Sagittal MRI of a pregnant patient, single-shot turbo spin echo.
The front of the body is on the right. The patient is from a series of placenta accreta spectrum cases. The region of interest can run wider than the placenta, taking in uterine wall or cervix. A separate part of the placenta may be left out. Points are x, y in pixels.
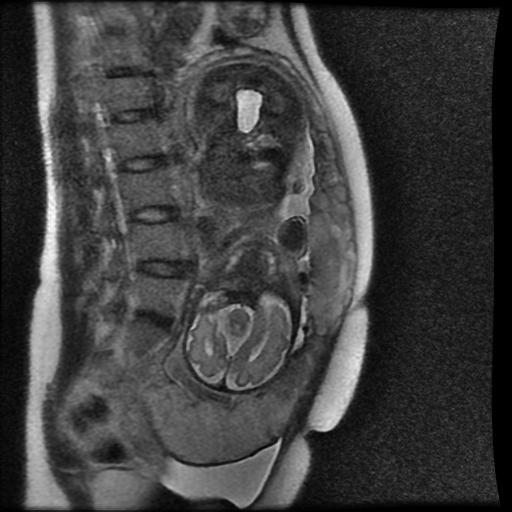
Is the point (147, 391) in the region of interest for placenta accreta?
Yes.
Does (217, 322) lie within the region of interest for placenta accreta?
No.
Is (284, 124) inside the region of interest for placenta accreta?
No.